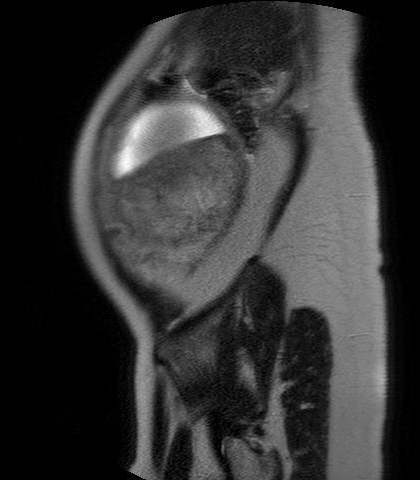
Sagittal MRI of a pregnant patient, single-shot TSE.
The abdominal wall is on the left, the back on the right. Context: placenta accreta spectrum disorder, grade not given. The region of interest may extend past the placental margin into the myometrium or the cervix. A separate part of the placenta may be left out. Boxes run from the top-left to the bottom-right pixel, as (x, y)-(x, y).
The placenta accreta region of interest spans about 25% of the picture's height.
Position of the placenta accreta region of interest: box (96, 137)-(242, 265).